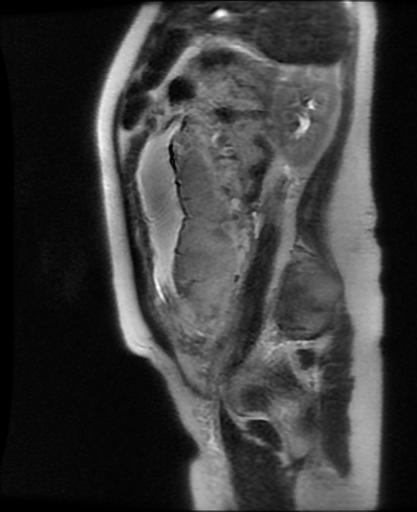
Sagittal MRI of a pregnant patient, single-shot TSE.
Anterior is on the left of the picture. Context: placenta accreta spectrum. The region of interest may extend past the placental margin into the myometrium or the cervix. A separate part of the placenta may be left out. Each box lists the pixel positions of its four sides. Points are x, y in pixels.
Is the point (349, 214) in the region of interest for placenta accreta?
No.
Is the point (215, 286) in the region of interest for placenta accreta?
Yes, it is inside.
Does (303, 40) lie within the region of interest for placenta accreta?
No.
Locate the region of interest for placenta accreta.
Region of interest for placenta accreta: box left=160, top=109, right=255, bottom=357.